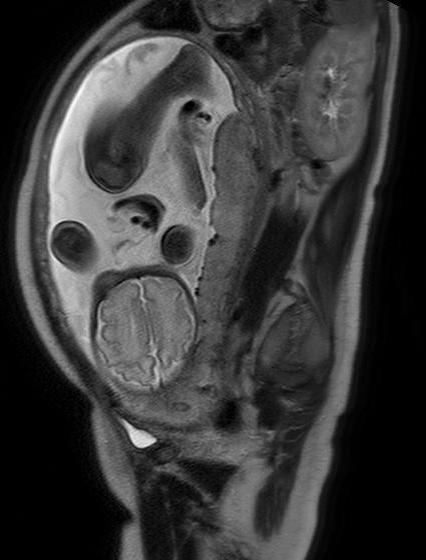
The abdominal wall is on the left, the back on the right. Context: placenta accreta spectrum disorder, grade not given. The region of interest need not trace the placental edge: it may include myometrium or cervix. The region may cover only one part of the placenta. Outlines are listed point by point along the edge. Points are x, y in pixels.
Sagittal MRI of the gravid uterus, single-shot turbo spin echo.
From top to bottom the placental region of interest covers roughly 55% of the picture. It takes up about 6% of the picture's area.
Placental region of interest: outline (239, 113) (267, 117) (267, 126) (262, 211) (244, 255) (224, 338) (227, 392) (222, 404) (197, 428) (173, 432) (129, 414) (120, 401) (166, 392) (185, 375) (197, 352) (201, 271) (211, 239) (218, 233) (213, 215) (218, 194) (217, 134) (229, 115).